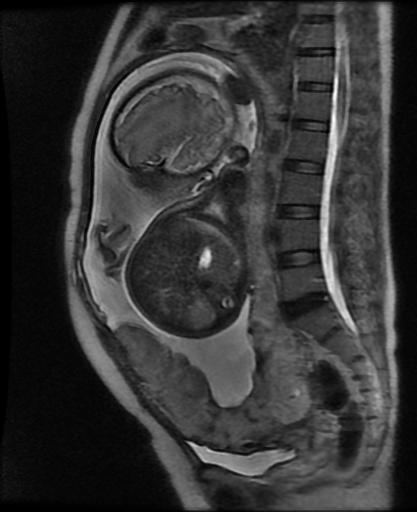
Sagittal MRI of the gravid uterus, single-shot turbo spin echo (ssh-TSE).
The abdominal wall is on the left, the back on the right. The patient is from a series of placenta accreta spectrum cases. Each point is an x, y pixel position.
Position of the maternal bowel: (269, 45).
Position of the maternal vertebral body: (315, 105).
Position of the amniotic fluid: (224, 359).
Position of the cervix: (280, 371).
Position of the rectum or sigmoid colon: (333, 396).